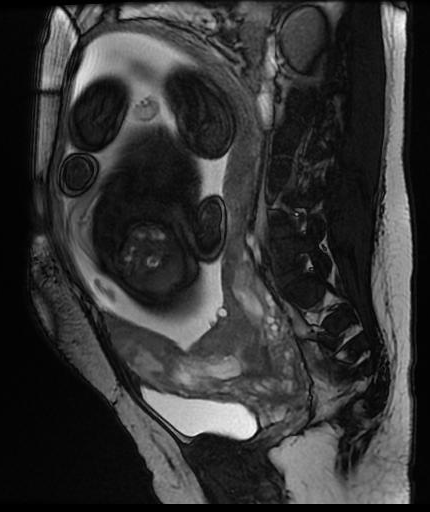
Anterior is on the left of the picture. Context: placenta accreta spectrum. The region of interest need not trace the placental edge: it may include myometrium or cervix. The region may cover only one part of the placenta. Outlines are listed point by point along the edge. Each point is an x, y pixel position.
Sagittal MRI of the gravid uterus, balanced steady-state free precession.
Position of the placental region of interest: outline 213,62 231,67 239,77 251,94 261,127 250,211 250,251 293,333 308,378 311,405 292,424 260,426 255,412 238,400 217,402 154,389 128,367 112,339 104,312 157,333 184,353 219,318 225,299 222,258 230,231 224,181 235,124 231,99 204,66.
- The region is at most about 25% as thick as it is long.